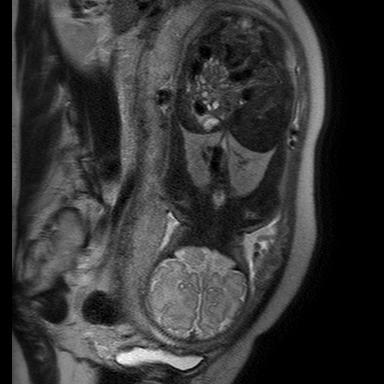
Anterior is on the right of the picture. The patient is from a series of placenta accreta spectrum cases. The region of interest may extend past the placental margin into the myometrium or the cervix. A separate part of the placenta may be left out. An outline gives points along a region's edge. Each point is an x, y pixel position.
MRI of the pelvis in pregnancy, sagittal plane, single-shot turbo spin echo.
Placenta accreta region of interest: outline (162, 16) (144, 43) (139, 67) (142, 127) (139, 175) (113, 275) (124, 315) (118, 324) (117, 340) (140, 346) (153, 346) (154, 340) (138, 312) (137, 284) (149, 267) (164, 226) (163, 207) (154, 185) (156, 165) (163, 155) (162, 123) (152, 94) (171, 70) (174, 33).
The region spans about 85% of the picture's height. At its thickest the region measures about 10% of its long extent.